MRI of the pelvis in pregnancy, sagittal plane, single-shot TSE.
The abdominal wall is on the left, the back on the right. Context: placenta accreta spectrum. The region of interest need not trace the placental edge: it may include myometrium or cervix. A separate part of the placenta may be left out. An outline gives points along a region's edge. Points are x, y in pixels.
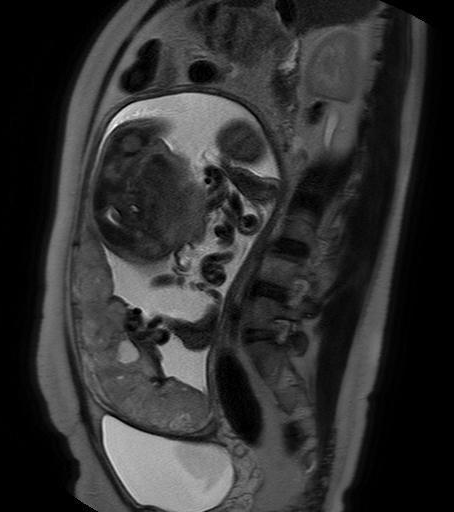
Region of interest for placenta accreta: outline (83, 210) (110, 269) (109, 299) (126, 305) (122, 317) (126, 334) (149, 354) (157, 379) (211, 394) (218, 425) (210, 434) (173, 437) (136, 427) (101, 407) (87, 388) (73, 338) (71, 295) (73, 248).
The region spans about 45% of the picture's height.